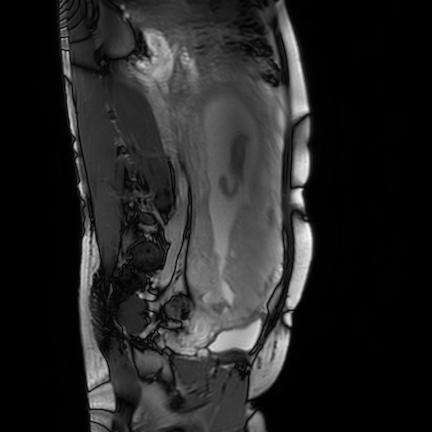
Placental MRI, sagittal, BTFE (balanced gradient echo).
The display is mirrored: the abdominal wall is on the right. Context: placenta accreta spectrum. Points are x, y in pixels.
Maternal bowel: (250, 28) and (164, 200).
Iliopsoas muscle: (133, 121).
Placenta: (247, 265).
Gluteal muscle: (111, 339).
Hip or thigh muscle: (153, 397).